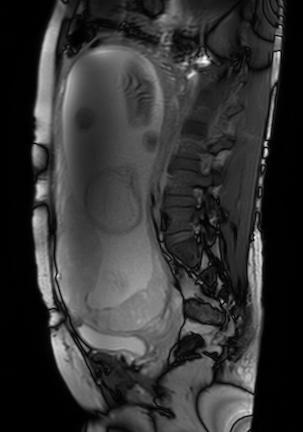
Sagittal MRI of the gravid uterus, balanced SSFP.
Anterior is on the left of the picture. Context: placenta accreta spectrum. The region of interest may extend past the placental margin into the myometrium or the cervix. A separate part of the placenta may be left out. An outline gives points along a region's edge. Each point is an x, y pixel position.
Measurements: The region of interest for placenta accreta fills about 6% of the picture.
Position of the region of interest for placenta accreta: outline (70, 198) (92, 225) (99, 245) (98, 270) (92, 290) (85, 297) (90, 310) (116, 308) (147, 289) (153, 270) (149, 224) (155, 228) (160, 249) (177, 283) (184, 316) (165, 345) (153, 343) (144, 335) (99, 332) (65, 305) (56, 279) (55, 261) (58, 224).